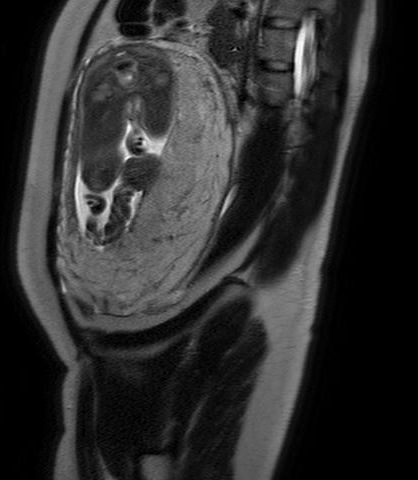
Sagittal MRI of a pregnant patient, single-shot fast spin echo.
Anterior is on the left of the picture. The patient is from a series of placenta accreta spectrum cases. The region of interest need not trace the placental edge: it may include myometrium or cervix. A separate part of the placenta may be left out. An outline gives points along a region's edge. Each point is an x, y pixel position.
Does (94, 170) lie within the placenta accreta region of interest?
No.
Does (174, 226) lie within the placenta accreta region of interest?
Yes, it is inside.
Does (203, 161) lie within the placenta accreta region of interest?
Yes.
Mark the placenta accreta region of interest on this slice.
Placenta accreta region of interest: outline 186,45 201,51 216,72 228,106 233,158 224,200 179,302 136,315 93,310 71,290 123,242 162,173 180,98 176,47.